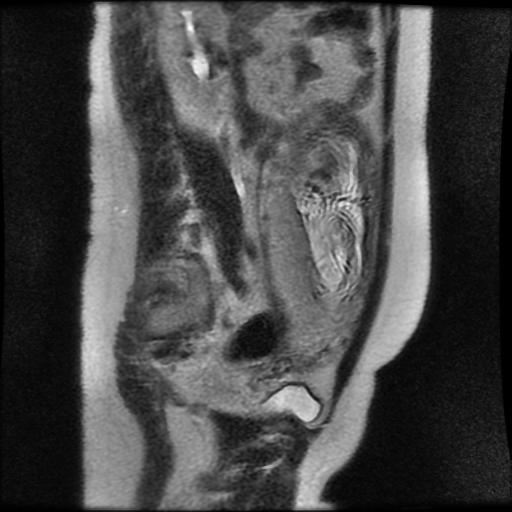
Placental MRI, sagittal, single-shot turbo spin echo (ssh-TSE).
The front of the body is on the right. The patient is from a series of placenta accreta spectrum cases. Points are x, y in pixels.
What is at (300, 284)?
Placenta.
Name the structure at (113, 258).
Subcutaneous fat.
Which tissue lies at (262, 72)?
Maternal bowel.
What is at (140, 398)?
Gluteal muscle.
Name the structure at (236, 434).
Hip or thigh muscle.